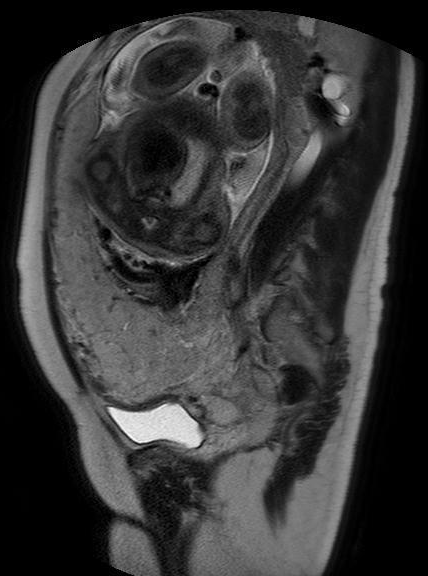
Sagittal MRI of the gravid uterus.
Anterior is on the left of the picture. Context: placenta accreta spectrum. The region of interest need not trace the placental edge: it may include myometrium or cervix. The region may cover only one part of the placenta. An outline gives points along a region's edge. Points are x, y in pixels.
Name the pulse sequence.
Single-shot TSE.
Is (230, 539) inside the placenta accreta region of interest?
No, it lies outside the region.
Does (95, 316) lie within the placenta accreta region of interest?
Yes.
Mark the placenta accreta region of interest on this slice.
Placenta accreta region of interest: outline (94, 78) (98, 128) (85, 149) (85, 197) (90, 234) (111, 281) (177, 318) (218, 247) (235, 241) (226, 291) (234, 360) (224, 380) (152, 406) (107, 397) (83, 370) (61, 333) (50, 276) (52, 145) (73, 96).